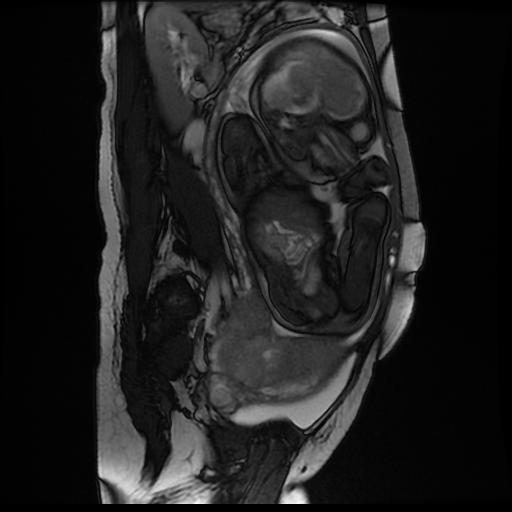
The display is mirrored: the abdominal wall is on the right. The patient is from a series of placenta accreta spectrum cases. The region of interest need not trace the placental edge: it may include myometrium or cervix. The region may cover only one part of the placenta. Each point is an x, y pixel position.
Placental MRI, sagittal, balanced steady-state free precession.
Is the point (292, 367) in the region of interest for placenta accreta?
Yes.
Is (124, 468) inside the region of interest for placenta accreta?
No, it lies outside the region.
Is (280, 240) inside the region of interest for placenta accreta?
No, it is outside.